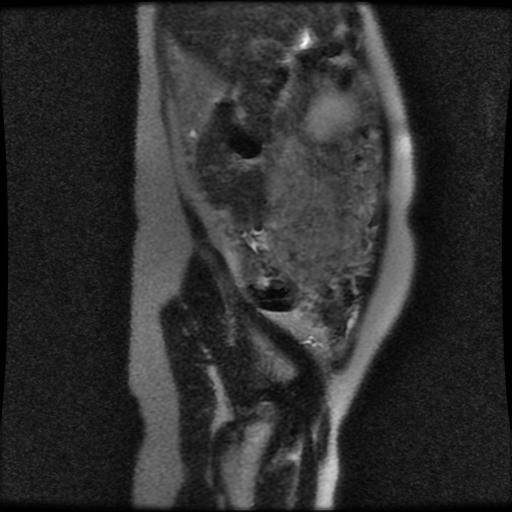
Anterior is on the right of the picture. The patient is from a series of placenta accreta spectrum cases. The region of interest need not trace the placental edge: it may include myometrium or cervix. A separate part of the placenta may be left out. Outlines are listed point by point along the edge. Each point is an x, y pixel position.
MRI of the pelvis in pregnancy, sagittal plane, single-shot TSE.
Position of the placenta accreta region of interest: outline 373,128 317,153 303,137 287,136 270,148 264,222 284,266 310,291 336,296 365,282 380,169.
The region takes up about 6% of the picture's area. It spans about 35% of the picture's height.